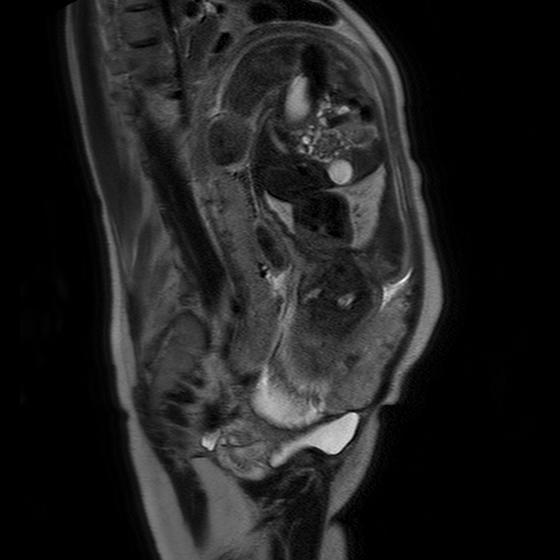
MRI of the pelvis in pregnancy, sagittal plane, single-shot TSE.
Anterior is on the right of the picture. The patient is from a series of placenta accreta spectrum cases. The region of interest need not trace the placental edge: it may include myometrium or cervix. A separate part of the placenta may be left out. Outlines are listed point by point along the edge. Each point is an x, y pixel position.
Measurements: The placental region of interest spans about 25% of the picture's height. At its thickest the region measures about 25% of its long extent.
Placental region of interest: outline 411,280 355,341 343,378 329,396 325,419 346,409 363,409 378,395 386,366 406,342.